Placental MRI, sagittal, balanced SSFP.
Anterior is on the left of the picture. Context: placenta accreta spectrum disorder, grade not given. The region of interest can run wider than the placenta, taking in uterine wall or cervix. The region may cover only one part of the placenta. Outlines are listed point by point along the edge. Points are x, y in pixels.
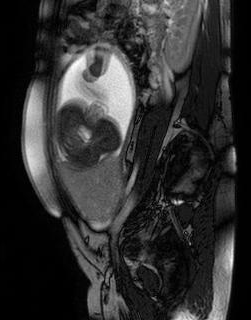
From top to bottom the placenta accreta region of interest covers roughly 25% of the picture.
Placenta accreta region of interest: outline 125,154 127,172 117,211 112,221 97,229 76,209 56,167 60,161 67,168 87,171 106,158.